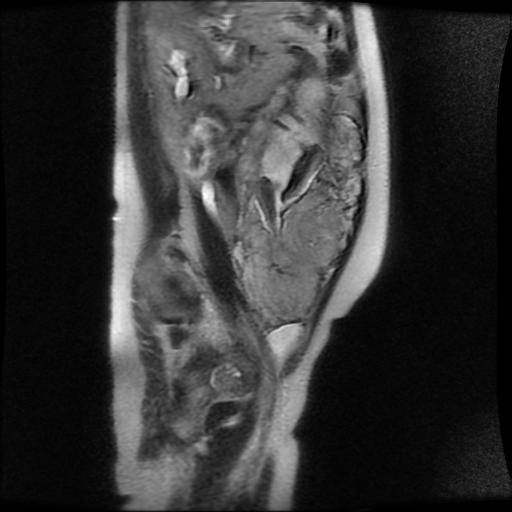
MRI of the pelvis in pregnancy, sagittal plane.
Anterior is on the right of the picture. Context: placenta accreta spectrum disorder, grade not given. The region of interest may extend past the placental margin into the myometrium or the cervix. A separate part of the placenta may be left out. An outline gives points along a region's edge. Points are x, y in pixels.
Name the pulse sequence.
Single-shot fast spin echo.
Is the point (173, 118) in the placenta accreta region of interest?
No.
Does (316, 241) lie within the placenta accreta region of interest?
Yes, it lies within the region.
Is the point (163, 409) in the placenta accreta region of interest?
No.
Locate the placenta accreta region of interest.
Placenta accreta region of interest: outline 271,97 255,119 246,143 237,191 242,227 237,268 256,322 264,331 306,319 336,273 358,195 358,152 355,141 346,137 327,155 320,174 289,210 280,229 269,235 261,228 250,191 275,103.